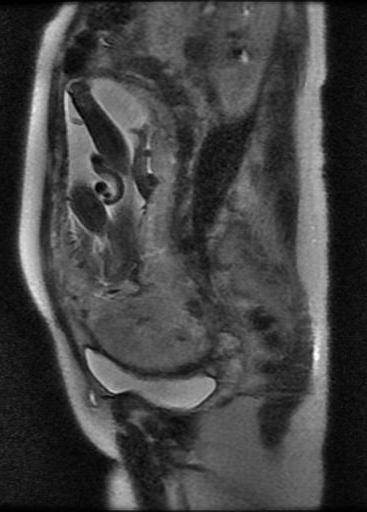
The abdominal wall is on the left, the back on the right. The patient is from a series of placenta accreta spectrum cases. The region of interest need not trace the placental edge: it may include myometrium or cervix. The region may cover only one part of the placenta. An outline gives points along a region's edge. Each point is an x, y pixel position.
MRI of the pelvis in pregnancy, sagittal plane, single-shot turbo spin echo.
Placental region of interest: outline 166,112 179,130 173,184 175,234 183,259 208,301 214,345 205,366 195,374 146,377 133,374 99,352 73,318 50,278 48,228 56,149 64,120 65,207 72,245 80,263 106,291 138,289 142,210 158,175 150,151 156,126.
The region spans about 50% of the picture's height.